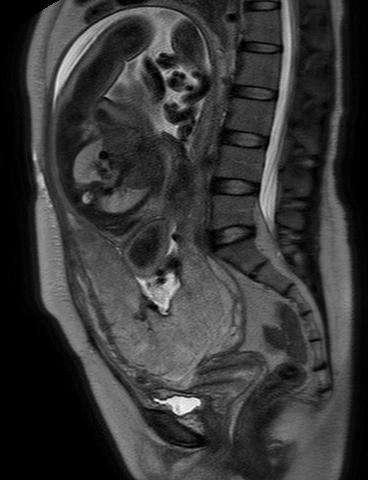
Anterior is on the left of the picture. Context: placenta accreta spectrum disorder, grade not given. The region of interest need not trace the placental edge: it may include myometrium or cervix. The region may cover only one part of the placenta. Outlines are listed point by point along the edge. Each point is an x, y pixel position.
Placental MRI, sagittal, single-shot turbo spin echo.
Position of the region of interest for placenta accreta: outline 212,89 217,128 206,178 208,253 232,276 242,308 239,343 224,352 257,351 265,365 251,395 235,397 133,382 88,325 69,257 69,228 81,229 115,248 153,309 165,317 171,312 182,283 179,237 189,225 197,189 194,133.
- The region takes up about 12% of the picture's area.